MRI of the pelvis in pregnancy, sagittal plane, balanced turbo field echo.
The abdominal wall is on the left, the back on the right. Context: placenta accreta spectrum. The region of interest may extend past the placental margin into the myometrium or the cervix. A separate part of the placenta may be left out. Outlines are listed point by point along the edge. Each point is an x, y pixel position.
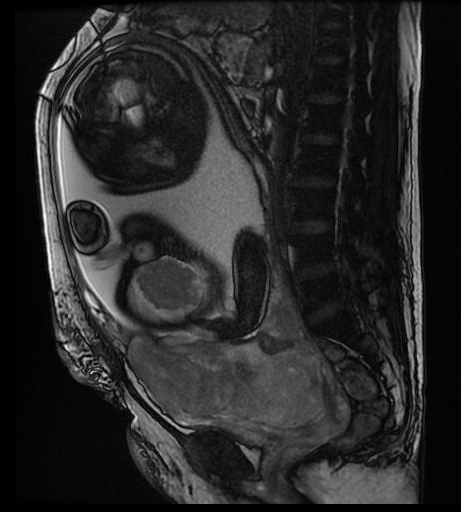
- From top to bottom the placenta accreta region of interest covers roughly 30% of the picture.
Placenta accreta region of interest: outline 284,290 347,404 345,420 328,436 256,446 214,427 179,424 153,400 118,340 124,330 238,342 257,335.